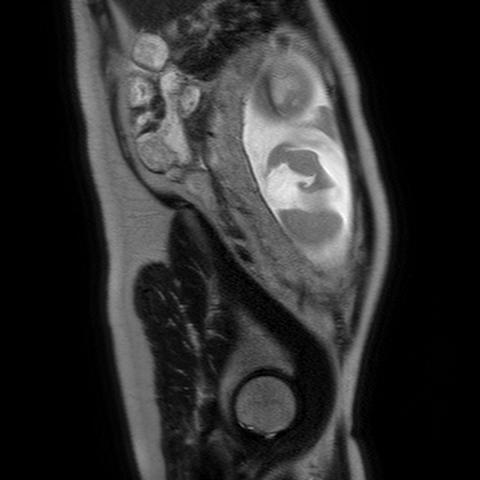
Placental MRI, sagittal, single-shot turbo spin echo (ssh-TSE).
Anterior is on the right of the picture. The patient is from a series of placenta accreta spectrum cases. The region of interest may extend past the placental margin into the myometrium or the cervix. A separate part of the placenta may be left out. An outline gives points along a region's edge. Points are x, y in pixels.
Region of interest for placenta accreta: outline (261, 46) (233, 53) (217, 76) (203, 149) (215, 194) (232, 241) (252, 271) (287, 297) (336, 301) (350, 280) (346, 262) (328, 271) (297, 254) (265, 208) (240, 147) (242, 95) (262, 57).
The region spans about 55% of the picture's height. It takes up about 5% of the picture's area.